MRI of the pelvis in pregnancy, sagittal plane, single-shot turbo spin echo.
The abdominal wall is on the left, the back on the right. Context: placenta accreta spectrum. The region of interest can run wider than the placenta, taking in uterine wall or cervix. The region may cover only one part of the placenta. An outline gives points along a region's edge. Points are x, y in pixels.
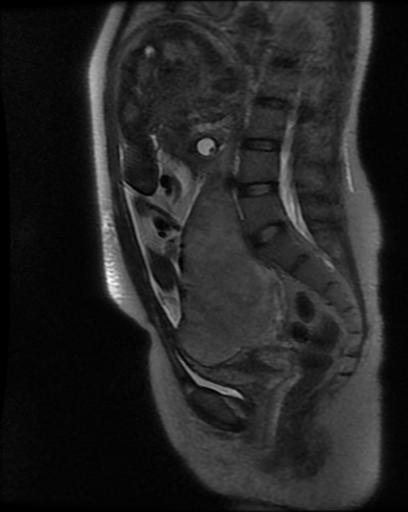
The placenta accreta region of interest fills about 8% of the picture.
{"placenta accreta region of interest": "outline 231,155 229,185 241,231 249,249 278,270 285,301 279,331 261,348 291,350 293,371 276,388 210,379 194,371 173,338 182,327 184,231 206,180"}